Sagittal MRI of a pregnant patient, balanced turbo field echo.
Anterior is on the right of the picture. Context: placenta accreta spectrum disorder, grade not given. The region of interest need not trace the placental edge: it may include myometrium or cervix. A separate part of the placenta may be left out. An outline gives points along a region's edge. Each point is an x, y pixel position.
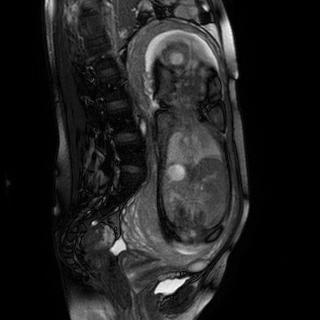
Placenta accreta region of interest: outline 181,18 150,21 132,36 125,55 127,80 145,119 150,165 141,188 120,211 123,237 128,250 141,251 150,258 135,253 120,255 119,261 132,286 165,272 200,271 211,261 209,249 194,255 172,253 162,242 155,219 155,149 151,136 151,118 142,91 145,47 154,34 176,29 197,33 214,46 212,38 204,31.
- From top to bottom the region covers roughly 85% of the picture.